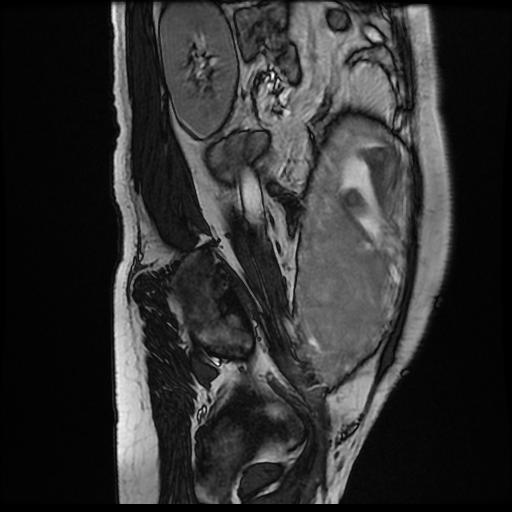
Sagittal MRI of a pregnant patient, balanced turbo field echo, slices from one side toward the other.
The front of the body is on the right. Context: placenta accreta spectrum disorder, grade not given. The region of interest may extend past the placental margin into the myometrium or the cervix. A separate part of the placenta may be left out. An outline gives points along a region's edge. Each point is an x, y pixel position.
Image 1: placenta accreta region of interest, outline (312, 181) (298, 240) (294, 312) (311, 365) (334, 387) (382, 340) (393, 292) (376, 249).
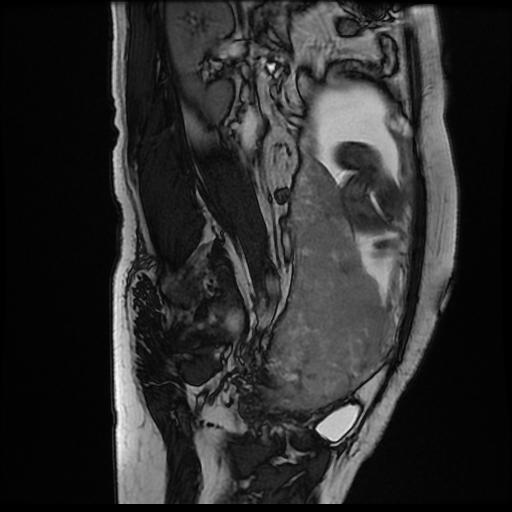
Image 2: region of interest, outline (307, 154) (289, 212) (292, 280) (267, 366) (288, 403) (318, 407) (344, 399) (382, 365) (391, 328) (377, 282) (359, 272) (332, 180).
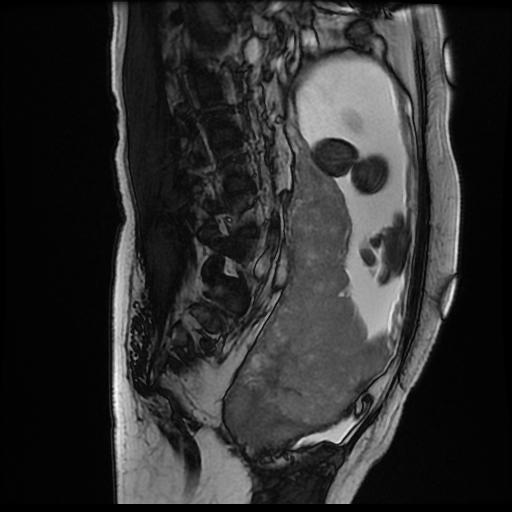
Image 3: region of interest, outline (300, 146) (289, 197) (288, 275) (224, 405) (222, 421) (256, 448) (278, 447) (327, 427) (388, 366) (389, 338) (366, 341) (365, 324) (348, 294) (342, 255) (349, 214) (331, 176).
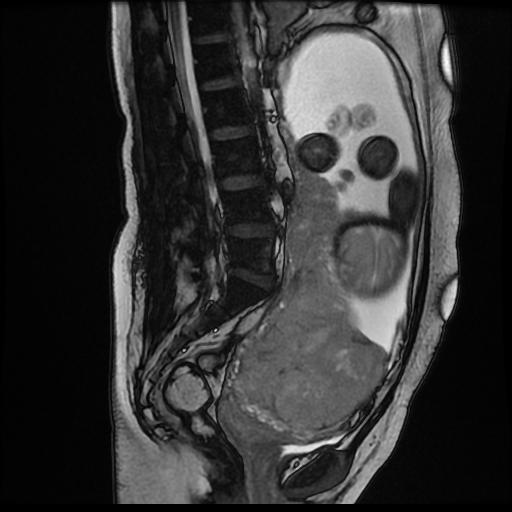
Image 4: region of interest, outline (292, 163) (294, 200) (281, 291) (231, 360) (219, 399) (221, 420) (242, 440) (308, 443) (347, 430) (364, 413) (387, 362) (383, 348) (351, 326) (334, 291) (328, 265) (332, 193) (322, 179).
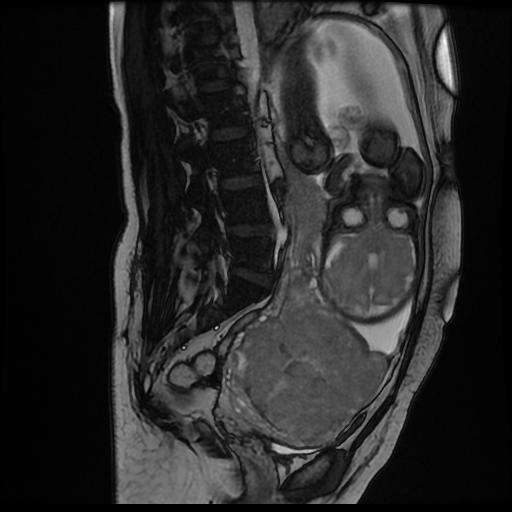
Image 5: region of interest, outline (285, 161) (287, 255) (268, 305) (228, 350) (224, 402) (246, 427) (313, 447) (329, 442) (377, 396) (394, 362) (388, 354) (373, 354) (321, 299) (315, 273) (321, 198).
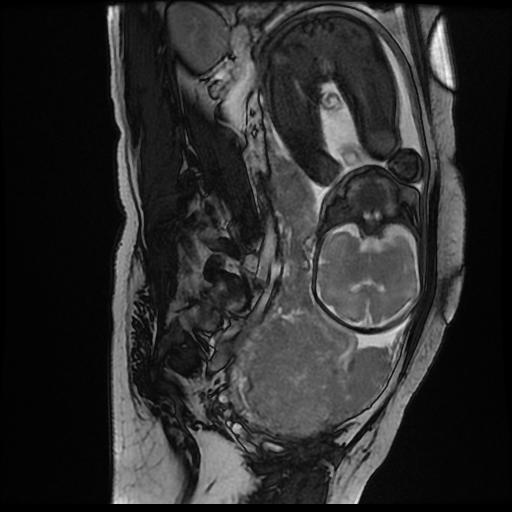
Image 6: region of interest, outline (270, 152) (283, 266) (268, 311) (233, 365) (232, 385) (247, 424) (266, 435) (300, 437) (364, 411) (390, 378) (392, 356) (387, 345) (358, 348) (313, 304) (307, 288) (312, 193).
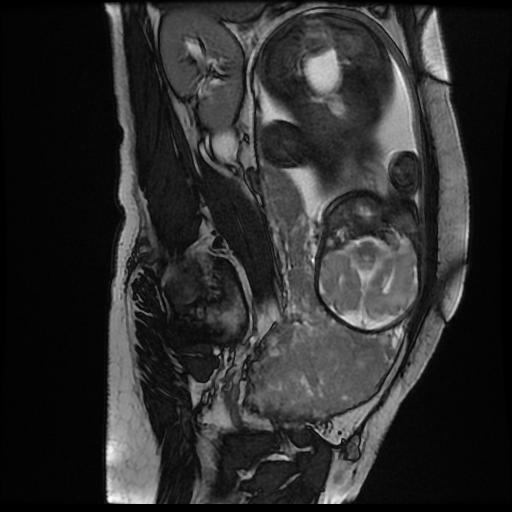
Image 7: region of interest, outline (263, 168) (289, 306) (255, 369) (250, 384) (252, 400) (266, 413) (294, 422) (324, 420) (366, 402) (377, 390) (393, 354) (376, 338) (351, 334) (323, 314) (313, 290) (308, 234) (296, 195) (285, 178).
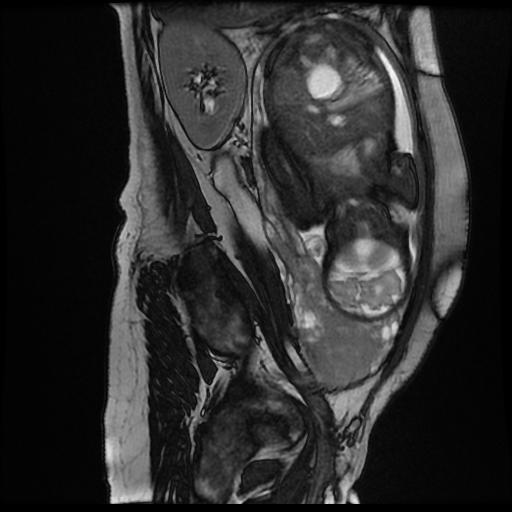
Image 8: region of interest, outline (265, 204) (265, 222) (294, 309) (299, 340) (318, 382) (342, 385) (366, 376) (386, 357) (397, 312) (378, 323) (341, 320) (326, 299) (314, 261).
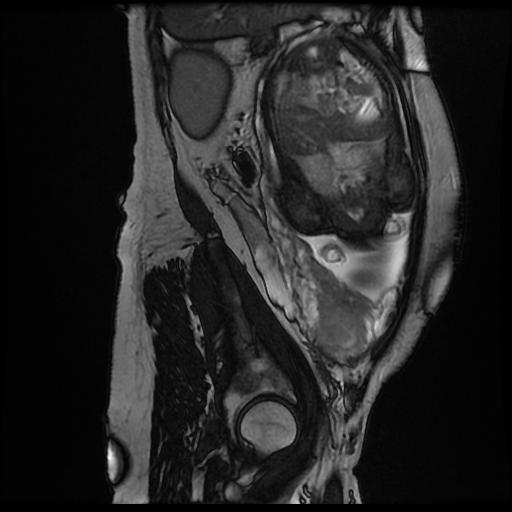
Image 9: region of interest, outline (272, 218) (286, 280) (313, 336) (329, 353) (358, 353) (386, 320) (383, 309) (343, 288).